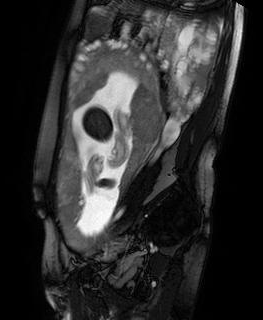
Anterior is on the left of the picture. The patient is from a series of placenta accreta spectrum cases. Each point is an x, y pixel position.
MRI of the pelvis in pregnancy, sagittal plane, balanced SSFP.
Position of the myometrium: (162, 115).
Position of the paraspinal muscle: (200, 126).
Position of the placenta: (142, 137).
Position of the amniotic fluid: (99, 205).
Position of the gluteal muscle: (173, 275).
Position of the hip or thigh muscle: (95, 298).